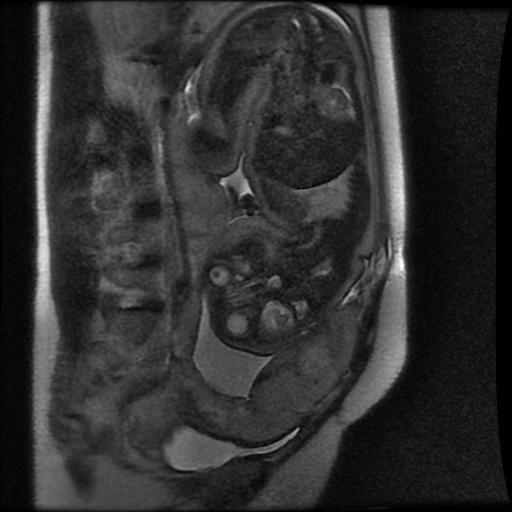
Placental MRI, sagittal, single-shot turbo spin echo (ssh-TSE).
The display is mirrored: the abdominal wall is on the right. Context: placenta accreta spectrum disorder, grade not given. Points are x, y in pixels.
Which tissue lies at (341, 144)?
Fetal trunk.
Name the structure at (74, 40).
Paraspinal muscle.
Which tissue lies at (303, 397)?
Placenta.
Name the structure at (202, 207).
Myometrium.
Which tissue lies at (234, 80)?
Fetal limb.